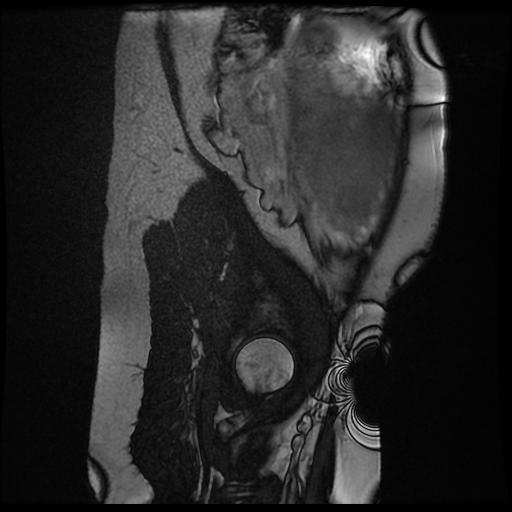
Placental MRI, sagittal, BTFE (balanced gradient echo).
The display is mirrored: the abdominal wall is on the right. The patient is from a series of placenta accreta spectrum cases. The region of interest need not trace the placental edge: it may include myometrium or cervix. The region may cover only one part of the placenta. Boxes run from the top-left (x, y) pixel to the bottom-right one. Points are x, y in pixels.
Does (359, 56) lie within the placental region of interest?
No.
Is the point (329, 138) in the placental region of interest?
Yes, it lies within the region.
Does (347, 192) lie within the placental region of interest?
Yes.
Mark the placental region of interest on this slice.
Placental region of interest: box (284, 57) to (395, 249).